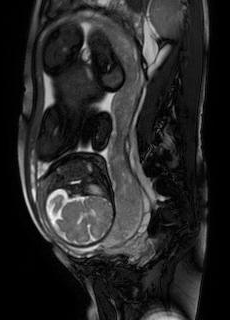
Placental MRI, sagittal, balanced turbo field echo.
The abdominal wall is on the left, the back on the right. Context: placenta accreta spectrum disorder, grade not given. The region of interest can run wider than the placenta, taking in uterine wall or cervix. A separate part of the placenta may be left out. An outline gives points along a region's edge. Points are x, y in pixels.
Position of the region of interest for placenta accreta: outline 100,8 125,24 139,49 143,85 126,130 124,153 138,187 147,197 149,209 146,225 138,239 125,246 105,250 97,249 111,232 116,220 117,203 116,179 110,165 117,133 113,102 121,89 126,71 108,33 89,15.
From top to bottom the region covers roughly 75% of the picture.